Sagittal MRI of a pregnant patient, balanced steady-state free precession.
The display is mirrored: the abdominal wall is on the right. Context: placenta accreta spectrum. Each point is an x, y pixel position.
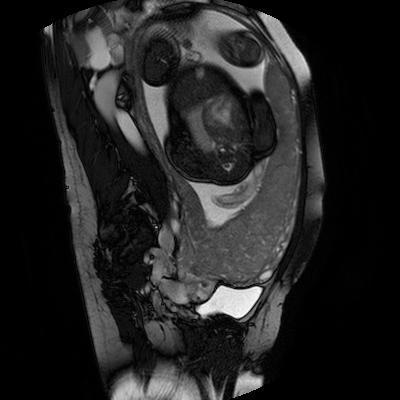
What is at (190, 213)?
Myometrium.
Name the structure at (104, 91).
Maternal kidney.
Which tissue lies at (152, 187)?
Iliopsoas muscle.
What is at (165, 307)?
Maternal bowel.
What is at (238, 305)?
Maternal bladder.